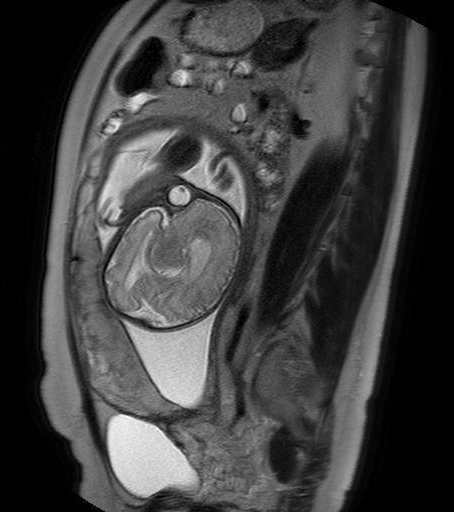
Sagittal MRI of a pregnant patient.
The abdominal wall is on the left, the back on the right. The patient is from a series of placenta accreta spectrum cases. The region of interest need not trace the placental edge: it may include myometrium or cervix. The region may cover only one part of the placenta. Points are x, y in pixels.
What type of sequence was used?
Single-shot TSE.
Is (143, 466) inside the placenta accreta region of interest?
No, it is outside.
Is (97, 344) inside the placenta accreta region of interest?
Yes, it is inside.